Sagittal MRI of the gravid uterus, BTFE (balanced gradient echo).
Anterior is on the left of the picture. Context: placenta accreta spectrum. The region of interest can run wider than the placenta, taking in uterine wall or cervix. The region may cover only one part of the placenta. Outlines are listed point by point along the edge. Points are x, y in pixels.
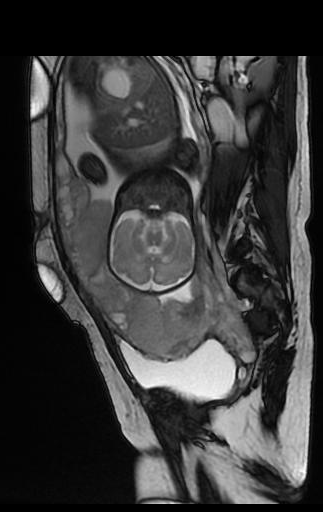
Position of the placental region of interest: outline 61,148 87,183 88,205 111,202 104,245 111,276 132,291 155,297 159,304 169,300 188,304 193,299 193,276 203,249 210,271 245,331 246,353 228,353 217,339 210,338 181,360 151,361 117,335 82,286 65,248 56,193.
Measurements: The region takes up about 8% of the picture's area.